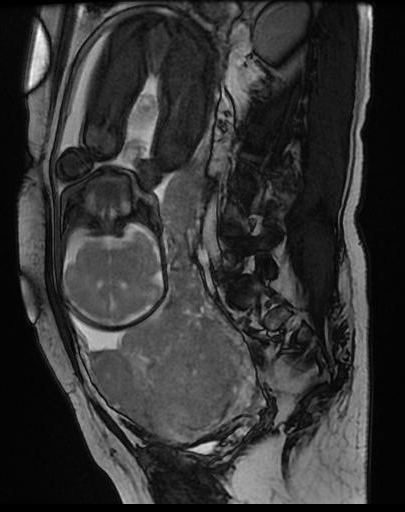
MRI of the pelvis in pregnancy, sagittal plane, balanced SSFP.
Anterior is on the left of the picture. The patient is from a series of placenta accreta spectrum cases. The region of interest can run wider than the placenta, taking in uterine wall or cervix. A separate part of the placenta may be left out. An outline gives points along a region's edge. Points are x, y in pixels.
- The placenta accreta region of interest spans about 55% of the picture's height.
- It fills about 10% of the picture.
Placenta accreta region of interest: outline 200,154 208,155 195,213 195,266 216,307 243,337 251,359 251,401 244,415 211,436 177,444 111,408 89,376 87,357 89,349 116,347 169,305 166,189.